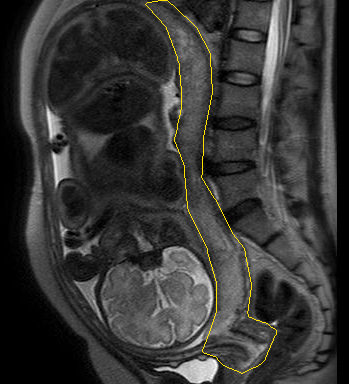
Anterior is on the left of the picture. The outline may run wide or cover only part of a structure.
Sagittal MRI of the gravid uterus, single-shot turbo spin echo, with an outline drawn in.
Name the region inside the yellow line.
The placental region of interest. It takes up about 8% of the picture's area. From top to bottom the region covers roughly 95% of the picture.